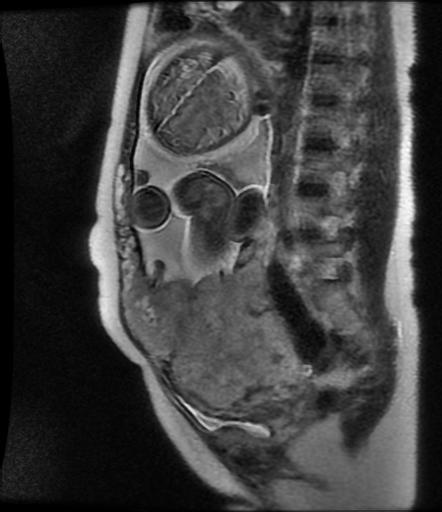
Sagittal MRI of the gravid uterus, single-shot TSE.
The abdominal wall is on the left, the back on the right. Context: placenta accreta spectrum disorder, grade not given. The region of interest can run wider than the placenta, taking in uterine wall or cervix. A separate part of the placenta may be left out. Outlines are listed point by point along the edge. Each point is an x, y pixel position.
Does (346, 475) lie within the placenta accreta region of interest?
No, it is outside.
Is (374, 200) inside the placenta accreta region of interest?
No, it is outside.
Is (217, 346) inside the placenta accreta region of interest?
Yes, it is inside.
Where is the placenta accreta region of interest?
Placenta accreta region of interest: outline 271,225 278,237 266,285 307,367 309,387 289,409 268,416 213,417 125,329 123,280 132,268 155,290 179,280 194,286 214,275 230,278 251,265 262,229.